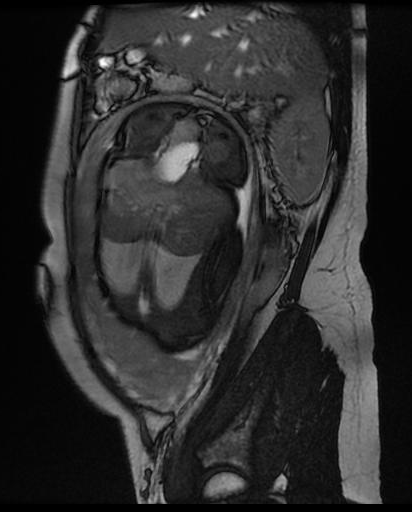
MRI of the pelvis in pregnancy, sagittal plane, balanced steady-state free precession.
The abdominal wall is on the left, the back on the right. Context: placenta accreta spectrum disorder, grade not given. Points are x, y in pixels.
Maternal liver: (123, 35).
Maternal kidney: (299, 133).
Placenta: (80, 196) and (90, 298).
Fetal limb: (211, 284).
Subcutaneous fat: (355, 436).
Gluteal muscle: (309, 453).